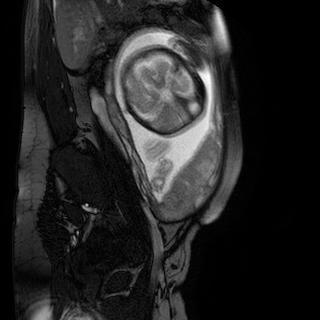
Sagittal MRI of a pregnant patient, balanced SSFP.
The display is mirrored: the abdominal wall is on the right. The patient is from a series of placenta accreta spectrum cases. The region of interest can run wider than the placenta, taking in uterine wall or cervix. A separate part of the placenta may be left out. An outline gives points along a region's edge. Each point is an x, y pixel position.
Placenta accreta region of interest: outline (215, 134) (207, 135) (165, 199) (151, 206) (155, 215) (170, 221) (191, 213) (212, 191) (222, 157) (222, 141).
At its thickest the region measures about 35% of its long extent. It fills about 3% of the picture.